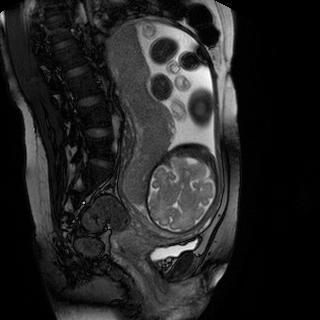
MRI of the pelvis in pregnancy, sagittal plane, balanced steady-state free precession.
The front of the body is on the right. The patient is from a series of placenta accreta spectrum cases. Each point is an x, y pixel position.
{"amniotic fluid": "(200, 78)", "placenta": "(139, 89)", "maternal vertebral body": "(81, 119)", "myometrium": "(129, 141)", "fetal brain": "(162, 201)", "rectum or sigmoid colon": "(116, 214)", "cervix": "(134, 250)"}